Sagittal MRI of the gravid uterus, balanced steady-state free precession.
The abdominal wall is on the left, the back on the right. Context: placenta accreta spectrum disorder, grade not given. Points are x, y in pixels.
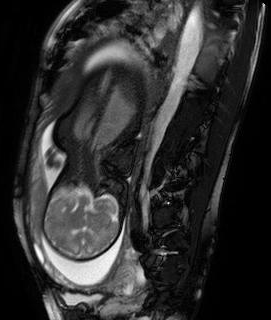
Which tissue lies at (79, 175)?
Fetal face or neck.
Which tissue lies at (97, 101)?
Fetal trunk.
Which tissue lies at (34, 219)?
Placenta.
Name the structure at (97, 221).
Fetal brain.
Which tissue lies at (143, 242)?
Rectum or sigmoid colon.